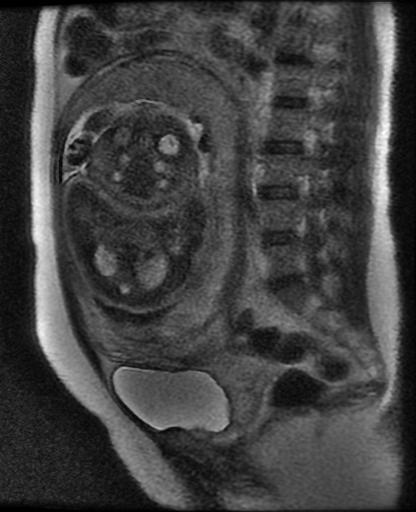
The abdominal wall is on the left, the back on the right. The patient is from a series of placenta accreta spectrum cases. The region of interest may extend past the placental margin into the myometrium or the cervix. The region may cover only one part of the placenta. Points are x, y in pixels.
Sagittal MRI of a pregnant patient, single-shot turbo spin echo (ssh-TSE).
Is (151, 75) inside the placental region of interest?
Yes, it is inside.
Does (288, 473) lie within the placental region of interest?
No.